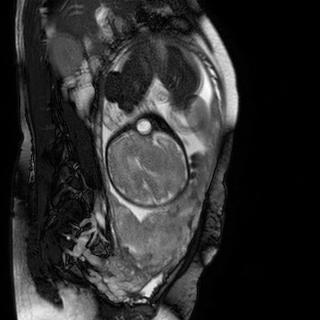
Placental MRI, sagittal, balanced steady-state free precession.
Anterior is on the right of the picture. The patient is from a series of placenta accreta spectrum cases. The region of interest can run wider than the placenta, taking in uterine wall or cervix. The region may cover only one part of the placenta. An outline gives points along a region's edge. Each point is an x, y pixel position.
Position of the placenta accreta region of interest: outline 212,153 203,161 188,192 167,213 151,214 141,224 134,219 127,207 121,206 115,196 108,192 113,242 132,264 148,276 163,270 187,250 215,161.
- From top to bottom the region covers roughly 40% of the picture.